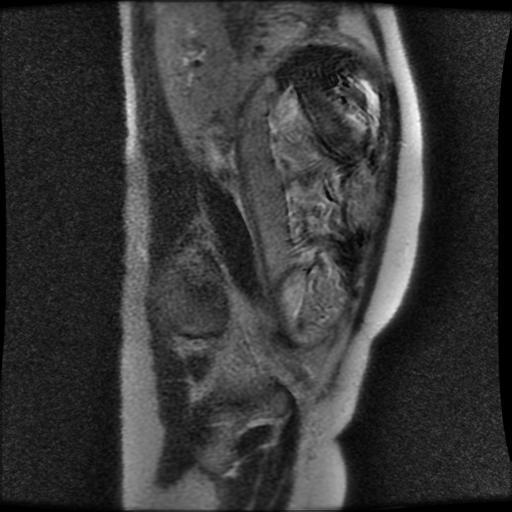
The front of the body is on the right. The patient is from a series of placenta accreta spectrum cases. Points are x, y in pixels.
Placental MRI, sagittal, single-shot turbo spin echo.
Placenta: (275, 254).
Gluteal muscle: (171, 371).
Hip or thigh muscle: (272, 468).